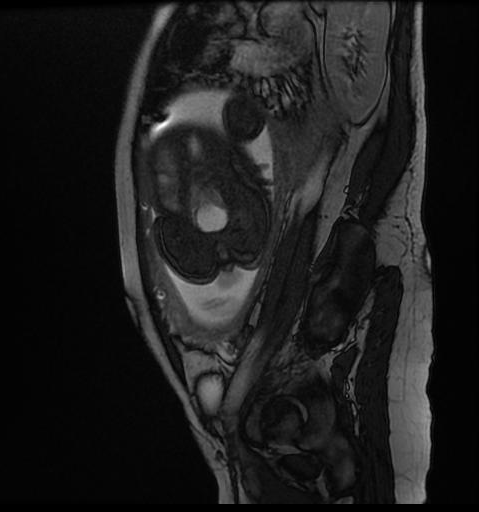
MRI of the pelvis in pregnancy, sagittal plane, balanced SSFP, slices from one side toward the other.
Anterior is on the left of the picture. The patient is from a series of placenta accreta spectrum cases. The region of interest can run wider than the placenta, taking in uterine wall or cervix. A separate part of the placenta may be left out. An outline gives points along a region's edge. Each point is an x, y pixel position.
Image 1: placental region of interest, outline (143, 155) (150, 231) (166, 274) (183, 308) (205, 327) (210, 327) (227, 323) (242, 312) (249, 303) (239, 324) (223, 338) (186, 334) (161, 304) (149, 257) (140, 206) (137, 158).
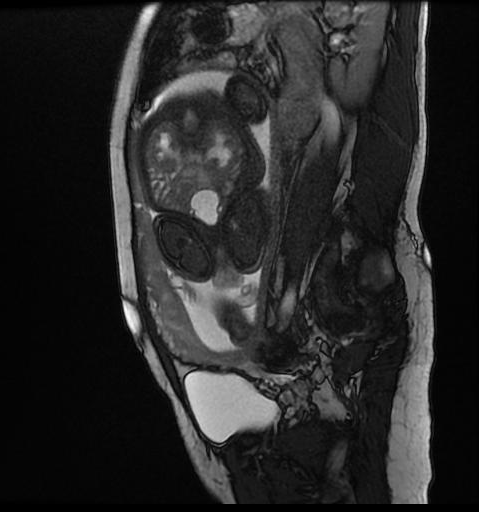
Image 2: region of interest, outline (134, 136) (141, 195) (166, 281) (206, 346) (250, 354) (251, 365) (236, 371) (190, 365) (171, 355) (152, 324) (128, 161).
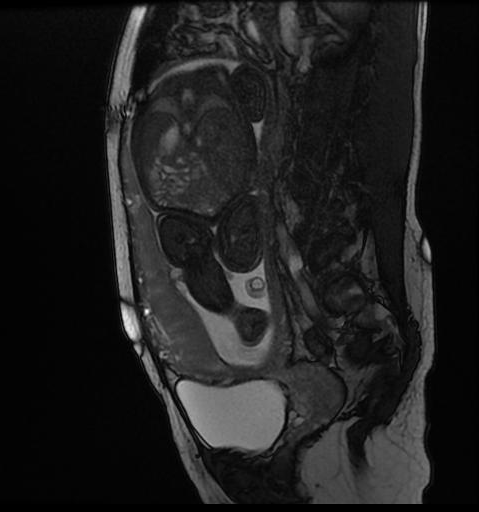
Image 3: region of interest, outline (120, 147) (130, 156) (163, 260) (215, 352) (245, 369) (319, 363) (338, 377) (340, 411) (317, 425) (293, 424) (280, 381) (253, 376) (225, 388) (182, 376) (161, 360) (149, 337) (128, 246).
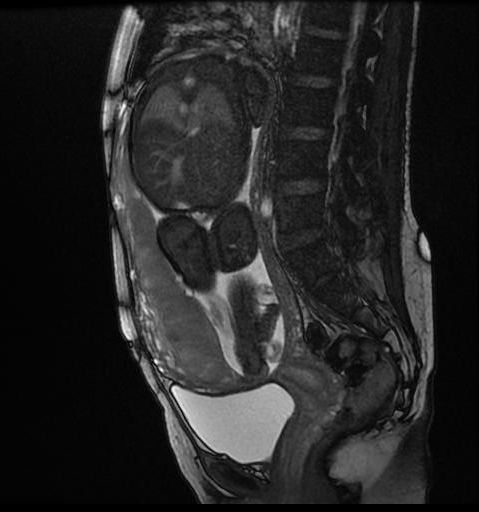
Image 4: region of interest, outline (121, 110) (127, 163) (141, 204) (153, 218) (165, 260) (179, 287) (199, 308) (229, 368) (254, 382) (254, 387) (225, 393) (186, 388) (159, 368) (148, 346) (137, 317) (129, 249) (109, 192) (111, 131); outline (302, 340) (344, 385) (336, 402) (321, 415) (313, 417) (301, 410) (292, 394) (274, 380).
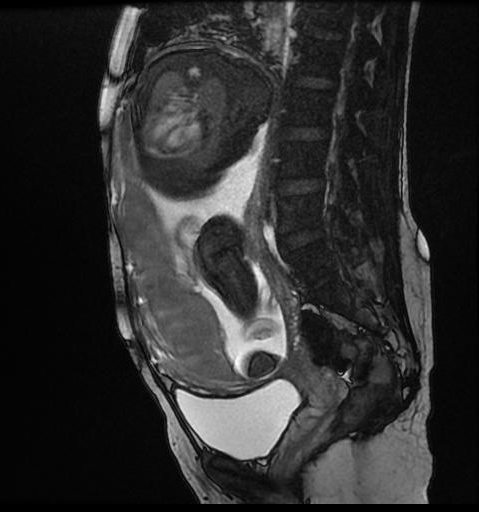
Image 5: region of interest, outline (123, 170) (152, 208) (182, 280) (212, 308) (223, 349) (237, 375) (265, 383) (225, 395) (197, 395) (163, 377) (147, 348) (133, 304) (115, 221) (115, 193).
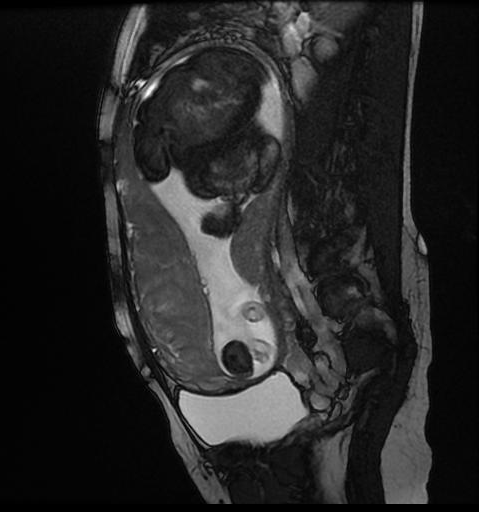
Image 6: region of interest, outline (124, 115) (131, 155) (176, 223) (191, 270) (210, 308) (210, 338) (218, 368) (236, 379) (260, 380) (247, 388) (213, 394) (175, 383) (155, 361) (140, 334) (128, 292) (114, 174).
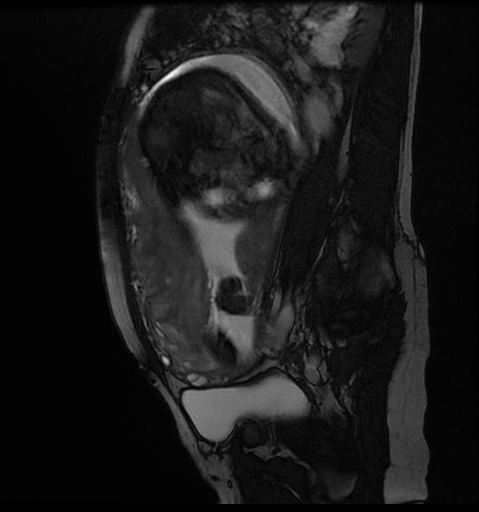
Image 7: region of interest, outline (134, 118) (139, 153) (173, 221) (197, 249) (207, 345) (225, 364) (255, 368) (231, 382) (191, 384) (171, 373) (142, 320) (118, 170) (124, 132).
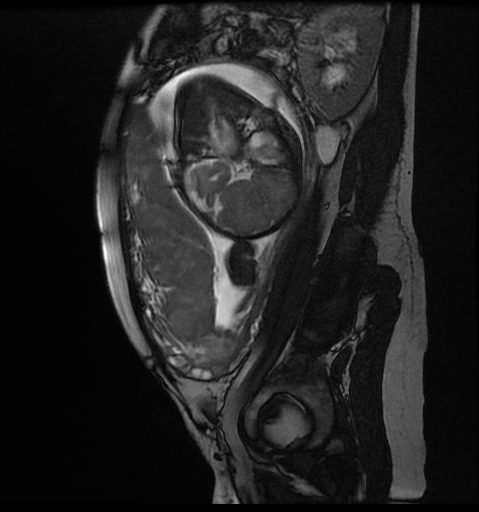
Image 8: region of interest, outline (145, 106) (174, 191) (212, 252) (211, 330) (241, 335) (254, 325) (248, 349) (221, 378) (179, 374) (144, 317) (124, 226) (122, 176) (130, 124).
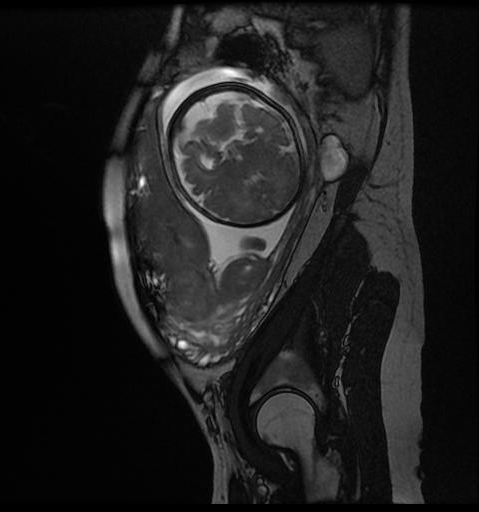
Image 9: region of interest, outline (161, 94) (160, 155) (179, 203) (205, 233) (215, 286) (221, 272) (243, 257) (282, 259) (263, 315) (235, 352) (213, 367) (176, 347) (143, 261) (133, 154) (145, 110).